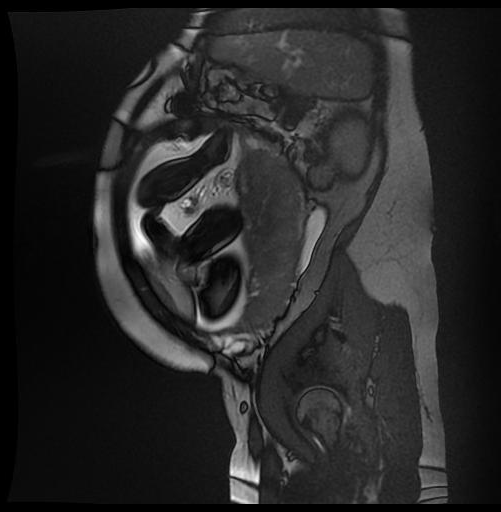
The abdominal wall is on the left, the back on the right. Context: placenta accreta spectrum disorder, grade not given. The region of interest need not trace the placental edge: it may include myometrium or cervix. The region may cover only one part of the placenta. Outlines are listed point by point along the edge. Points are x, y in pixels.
Sagittal MRI of a pregnant patient, BTFE (balanced gradient echo).
Measurements: The region of interest for placenta accreta is at most about 30% as thick as it is long. It takes up about 4% of the picture's area.
Region of interest for placenta accreta: outline (256, 129) (276, 145) (297, 172) (305, 224) (297, 274) (279, 324) (264, 343) (228, 355) (203, 338) (228, 331) (247, 310) (247, 232) (236, 173) (244, 158) (244, 135).